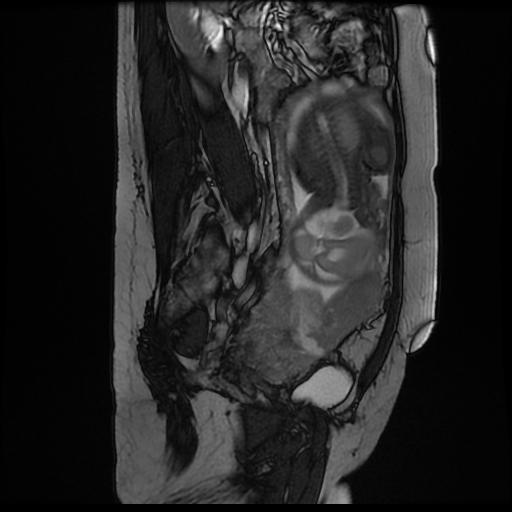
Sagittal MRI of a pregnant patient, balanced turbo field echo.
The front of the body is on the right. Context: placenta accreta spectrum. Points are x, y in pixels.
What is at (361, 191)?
Fetal limb.
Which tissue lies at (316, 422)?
Pubic bone.
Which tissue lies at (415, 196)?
Subcutaneous fat.
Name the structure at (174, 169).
Paraspinal muscle.
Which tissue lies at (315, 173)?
Fetal trunk.